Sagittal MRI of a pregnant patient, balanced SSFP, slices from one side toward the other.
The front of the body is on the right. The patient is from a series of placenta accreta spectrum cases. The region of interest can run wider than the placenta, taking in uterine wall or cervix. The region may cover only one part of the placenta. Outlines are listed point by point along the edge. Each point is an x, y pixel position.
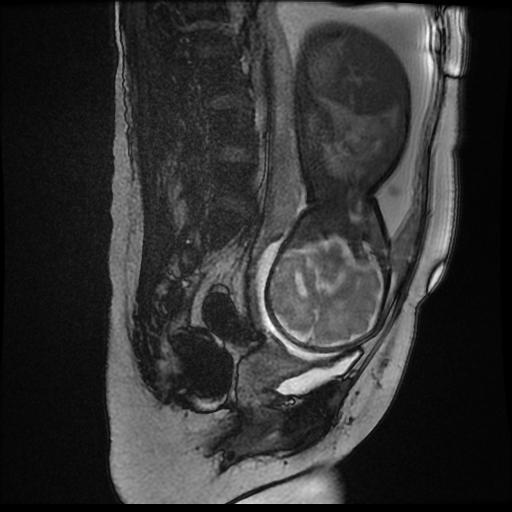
Image 1: placental region of interest, outline 261,8 258,16 270,107 270,201 250,256 246,280 250,314 260,331 261,342 239,362 236,392 260,390 316,362 290,356 260,323 255,302 254,259 263,245 283,233 294,213 299,194 292,143 291,58 272,13.
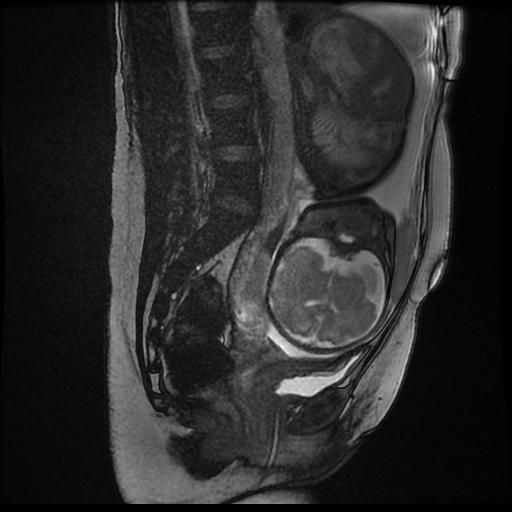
Image 2: region of interest, outline 263,5 257,18 255,52 269,102 260,191 263,209 258,223 245,236 230,276 236,320 231,344 236,354 234,385 250,390 291,368 281,351 265,339 261,304 265,269 285,220 292,151 291,105 278,35 272,11.
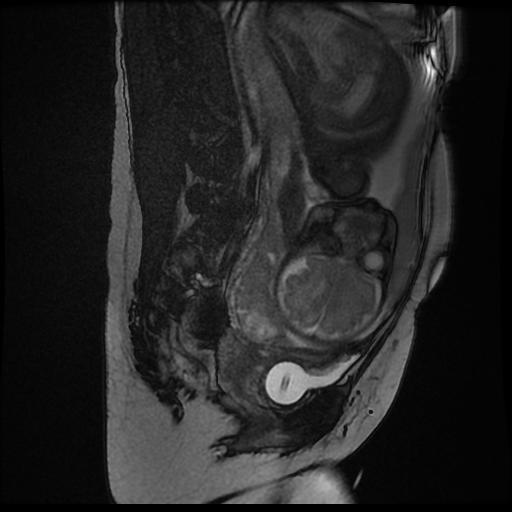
Image 3: region of interest, outline 246,7 239,36 239,71 258,132 261,175 258,210 224,289 230,325 217,341 217,378 224,388 248,387 286,345 267,285 301,194 296,113 260,37 259,16.
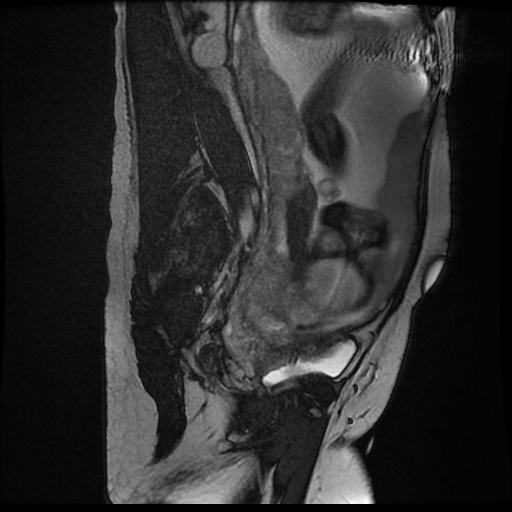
Image 4: region of interest, outline 245,8 233,40 231,68 257,154 263,210 254,247 241,259 238,290 228,305 228,319 220,329 225,370 234,380 250,377 299,346 288,314 289,280 295,256 305,241 311,207 293,106 266,66.
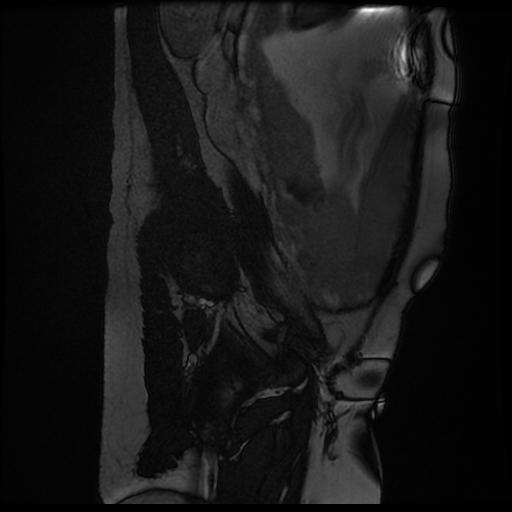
Image 5: region of interest, outline 245,36 236,41 238,73 265,203 284,262 308,298 322,309 334,312 371,301 389,272 405,217 413,156 411,101 407,93 371,166 356,213 337,186 322,193 313,161 313,137 306,122.
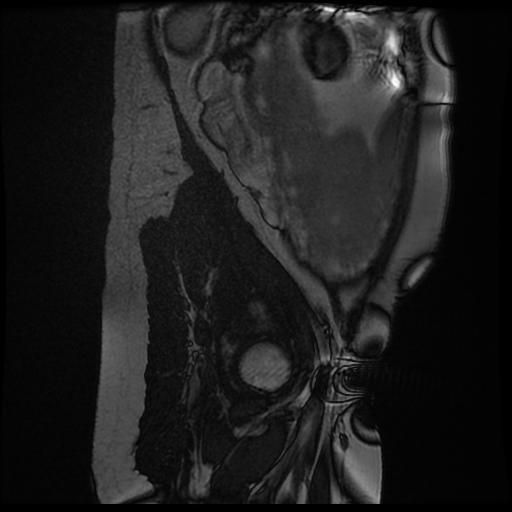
Image 6: region of interest, outline 278,24 261,39 254,111 273,138 283,223 294,246 323,279 341,282 367,262 397,202 406,133 397,104 382,116 375,157 365,153 353,129 326,135 303,76 291,68.